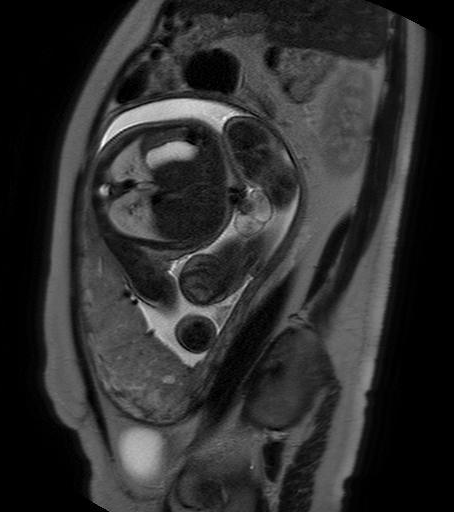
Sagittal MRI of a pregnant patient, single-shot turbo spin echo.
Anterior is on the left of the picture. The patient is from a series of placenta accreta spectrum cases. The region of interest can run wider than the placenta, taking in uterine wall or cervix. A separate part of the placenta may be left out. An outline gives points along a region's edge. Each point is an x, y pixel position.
{"region of interest for placenta accreta": "outline 86,207 143,320 142,333 190,369 201,363 205,380 194,406 171,424 131,416 94,380 81,336 76,263"}
At its thickest the region measures about 30% of its long extent. It takes up about 5% of the picture's area.